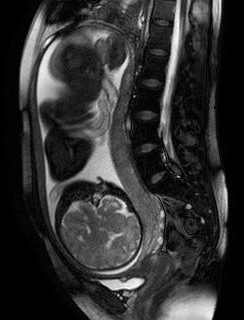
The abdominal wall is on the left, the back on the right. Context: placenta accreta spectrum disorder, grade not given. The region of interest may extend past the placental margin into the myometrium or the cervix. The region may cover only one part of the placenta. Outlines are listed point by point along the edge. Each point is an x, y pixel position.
Sagittal MRI of a pregnant patient, balanced SSFP.
The placental region of interest is at most about 15% as thick as it is long.
Position of the placental region of interest: outline 132,58 129,139 139,175 163,207 166,219 161,251 168,252 172,261 171,273 164,280 152,283 144,277 123,274 139,258 144,232 142,219 116,169 111,146 113,114 127,65.